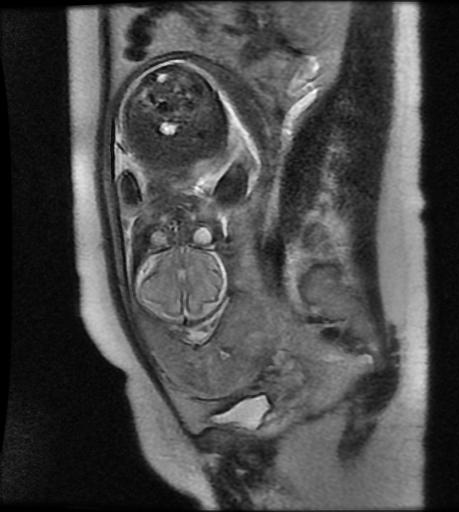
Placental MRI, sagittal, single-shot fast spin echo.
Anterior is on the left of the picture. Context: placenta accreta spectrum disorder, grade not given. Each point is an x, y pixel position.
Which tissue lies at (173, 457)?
Subcutaneous fat.
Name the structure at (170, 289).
Fetal brain.
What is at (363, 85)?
Paraspinal muscle.
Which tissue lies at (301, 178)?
Iliopsoas muscle.
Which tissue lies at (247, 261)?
Placenta.